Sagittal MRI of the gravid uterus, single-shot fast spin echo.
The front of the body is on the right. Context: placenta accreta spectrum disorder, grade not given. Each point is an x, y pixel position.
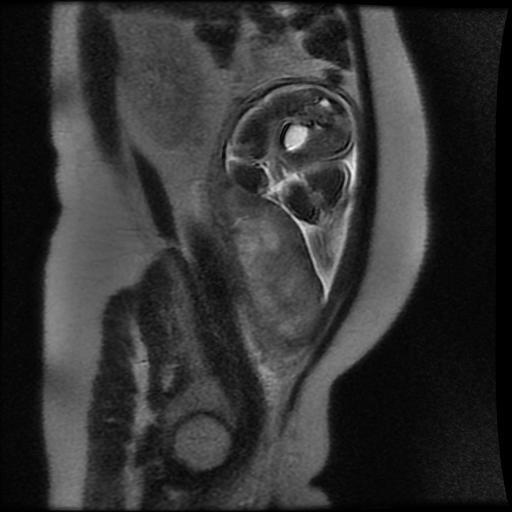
Position of the paraspinal muscle: (101, 58).
Position of the subcutaneous fat: (399, 83), (410, 223) and (83, 340).
Position of the maternal kidney: (145, 128).
Position of the fetal trunk: (325, 145).
Position of the myometrium: (220, 191).
Position of the placenta: (296, 249).
Position of the iliopsoas muscle: (213, 306).